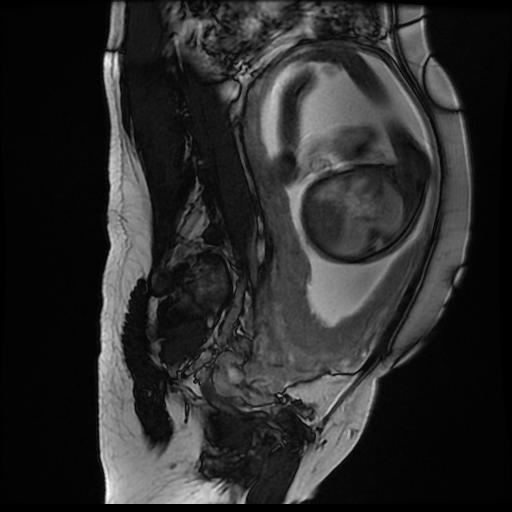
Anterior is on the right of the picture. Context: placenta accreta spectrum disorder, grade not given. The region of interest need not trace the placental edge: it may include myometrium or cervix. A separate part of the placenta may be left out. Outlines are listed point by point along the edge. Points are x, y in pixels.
MRI of the pelvis in pregnancy, sagittal plane, BTFE (balanced gradient echo).
Position of the placental region of interest: outline 250,90 244,105 244,141 261,187 270,238 256,295 256,332 273,359 303,369 351,373 366,358 416,277 423,233 389,268 380,293 363,310 334,326 317,323 306,308 306,267 286,200 266,169.
The region takes up about 5% of the picture's area. From top to bottom the region covers roughly 55% of the picture.